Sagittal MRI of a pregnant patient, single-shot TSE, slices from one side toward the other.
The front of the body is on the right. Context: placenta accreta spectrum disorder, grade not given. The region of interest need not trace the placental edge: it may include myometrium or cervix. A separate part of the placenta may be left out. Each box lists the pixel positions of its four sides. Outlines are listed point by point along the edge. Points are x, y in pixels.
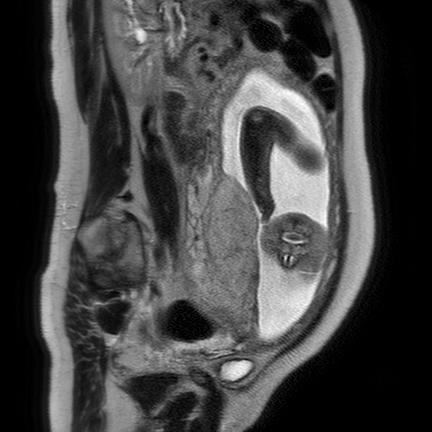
Image 1: region of interest for placenta accreta, box left=186, top=173, right=256, bottom=338.
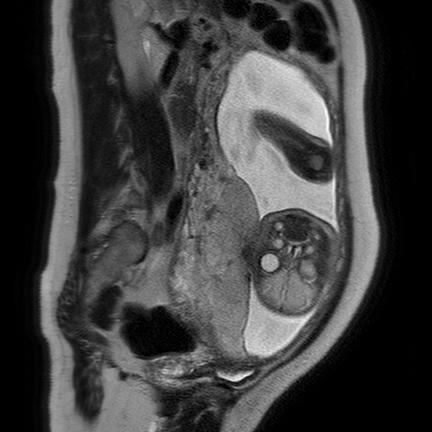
Image 2: region of interest, box left=172, top=164, right=256, bottom=364.
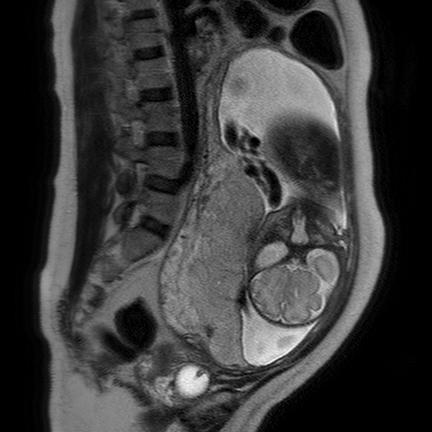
Image 3: region of interest, box left=160, top=143, right=262, bottom=375.
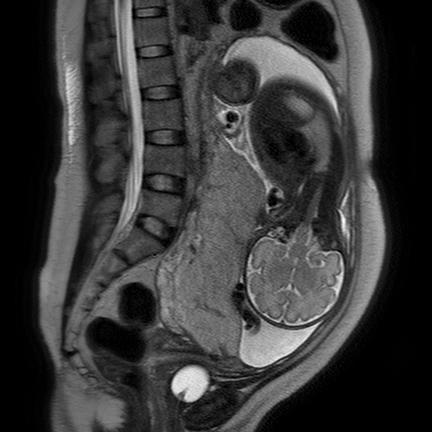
Image 4: region of interest, outline (200, 126) (202, 170) (183, 230) (158, 269) (163, 322) (191, 340) (153, 335) (146, 359) (152, 371) (187, 362) (219, 377) (237, 376) (247, 373) (236, 357) (240, 314) (230, 296) (258, 216) (261, 188) (246, 161).
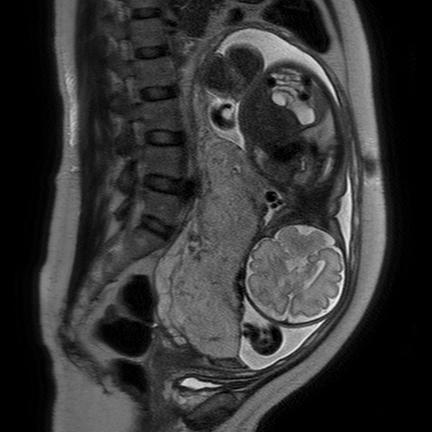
Image 5: region of interest, box left=149, top=130, right=262, bottom=379.
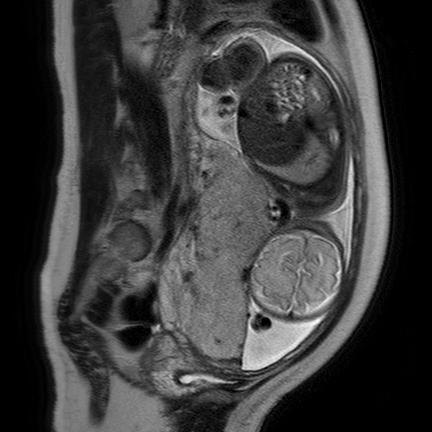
Image 6: region of interest, box left=160, top=127, right=269, bottom=374.
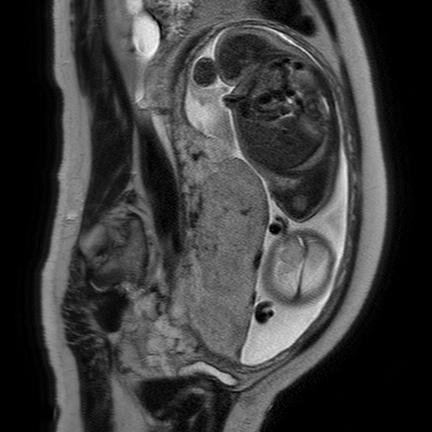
Image 7: region of interest, box left=171, top=136, right=266, bottom=363.
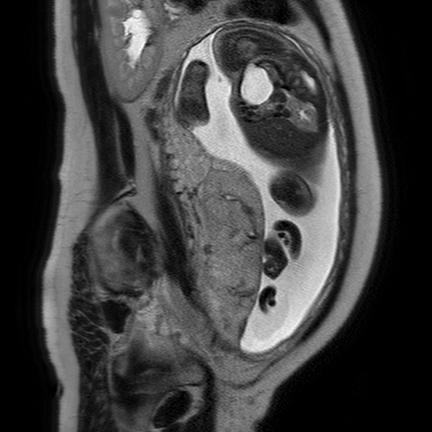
Image 8: region of interest, box left=167, top=160, right=261, bottom=350.
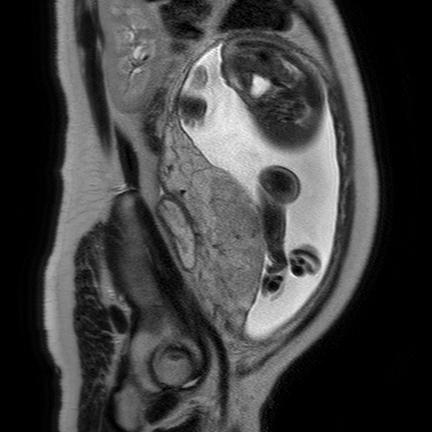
Image 9: region of interest, outline (205, 168) (163, 179) (192, 226) (195, 274) (203, 296) (230, 333) (241, 337) (262, 261) (257, 215) (229, 175).